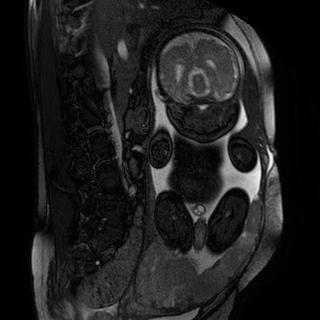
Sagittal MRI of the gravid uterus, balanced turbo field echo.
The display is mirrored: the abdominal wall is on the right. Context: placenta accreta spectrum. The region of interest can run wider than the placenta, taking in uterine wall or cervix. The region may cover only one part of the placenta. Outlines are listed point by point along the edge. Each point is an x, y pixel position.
Region of interest for placenta accreta: outline 148,170 143,243 133,280 125,293 125,302 133,311 158,316 178,313 206,301 228,284 247,264 254,251 264,217 258,197 233,247 213,267 198,276 195,274 197,268 169,249 156,229.
The region takes up about 7% of the picture's area.